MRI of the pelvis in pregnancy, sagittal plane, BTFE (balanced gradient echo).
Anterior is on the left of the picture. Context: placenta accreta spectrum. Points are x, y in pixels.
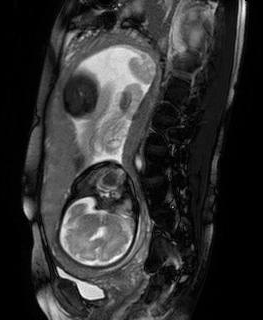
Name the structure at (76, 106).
Fetal limb.
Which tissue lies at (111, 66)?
Amniotic fluid.
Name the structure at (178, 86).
Maternal vertebral body.
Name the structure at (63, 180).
Placenta.
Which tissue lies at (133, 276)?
Cervix.